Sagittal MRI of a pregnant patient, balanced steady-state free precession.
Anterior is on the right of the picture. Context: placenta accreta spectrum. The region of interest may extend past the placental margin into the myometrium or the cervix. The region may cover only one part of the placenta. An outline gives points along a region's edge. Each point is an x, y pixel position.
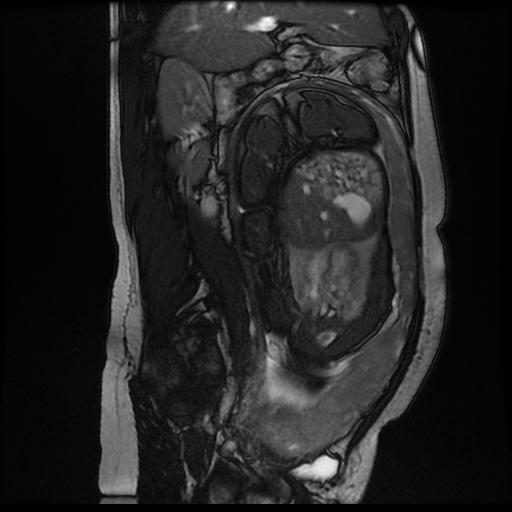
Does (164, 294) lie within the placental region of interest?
No.
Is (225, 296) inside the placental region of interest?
No, it is outside.
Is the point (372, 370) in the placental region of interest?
Yes.
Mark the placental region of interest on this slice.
Placental region of interest: outline 385,121 377,121 388,156 389,227 400,265 397,322 310,408 288,409 250,383 243,392 243,419 255,429 270,457 294,461 343,438 385,388 411,335 416,297 411,167 398,126.